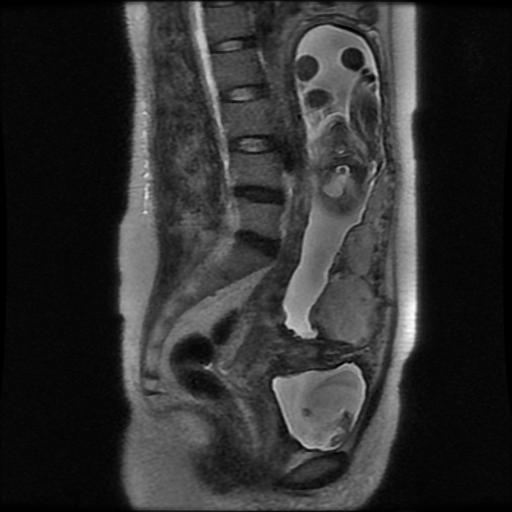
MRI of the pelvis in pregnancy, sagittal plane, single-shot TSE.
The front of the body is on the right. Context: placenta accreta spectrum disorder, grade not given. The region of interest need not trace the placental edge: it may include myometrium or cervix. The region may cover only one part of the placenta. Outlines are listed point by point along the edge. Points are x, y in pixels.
- The placenta accreta region of interest spans about 45% of the picture's height.
- It takes up about 7% of the picture's area.
Placenta accreta region of interest: outline 387,159 375,178 361,221 346,236 316,298 309,319 319,331 309,338 293,335 283,316 310,217 311,195 303,178 297,184 290,226 276,258 220,342 219,365 241,382 301,367 341,364 359,355 377,333 385,308 383,282 394,188.